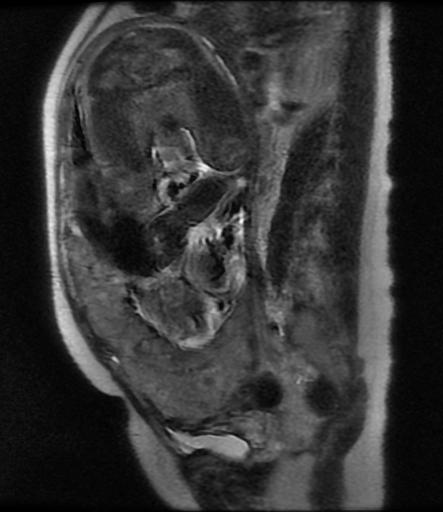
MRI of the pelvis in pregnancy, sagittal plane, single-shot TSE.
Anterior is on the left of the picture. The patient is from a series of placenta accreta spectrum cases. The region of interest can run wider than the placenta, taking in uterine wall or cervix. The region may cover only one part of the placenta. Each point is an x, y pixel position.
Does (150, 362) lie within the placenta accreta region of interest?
Yes.
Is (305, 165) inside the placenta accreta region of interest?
No, it lies outside the region.
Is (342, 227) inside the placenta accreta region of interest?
No.